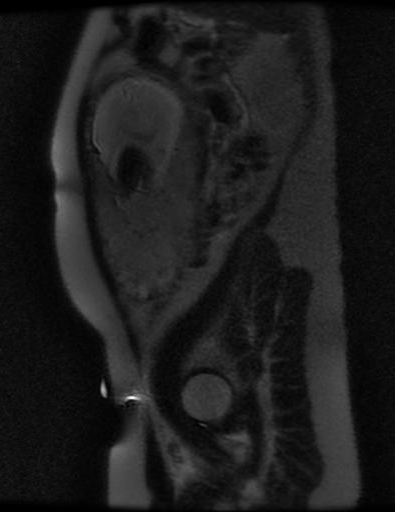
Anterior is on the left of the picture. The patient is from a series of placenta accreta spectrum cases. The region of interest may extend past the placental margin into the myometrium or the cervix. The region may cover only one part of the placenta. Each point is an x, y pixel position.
Sagittal MRI of a pregnant patient, single-shot fast spin echo.
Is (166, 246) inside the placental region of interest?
Yes, it lies within the region.
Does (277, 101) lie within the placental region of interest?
No, it is outside.
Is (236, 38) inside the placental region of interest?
No.